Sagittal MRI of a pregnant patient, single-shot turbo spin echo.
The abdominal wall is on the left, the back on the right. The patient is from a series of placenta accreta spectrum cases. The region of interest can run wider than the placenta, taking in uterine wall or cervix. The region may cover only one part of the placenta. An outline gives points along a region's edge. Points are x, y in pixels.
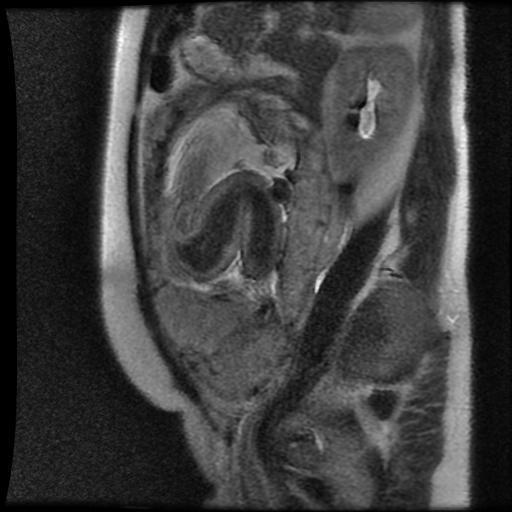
- The placental region of interest spans about 55% of the picture's height.
- At its thickest the region measures about 30% of its long extent.
Placental region of interest: outline 299,127 317,129 321,163 348,222 315,277 279,379 246,409 214,393 193,369 176,348 152,299 170,283 207,297 239,290 251,312 273,325.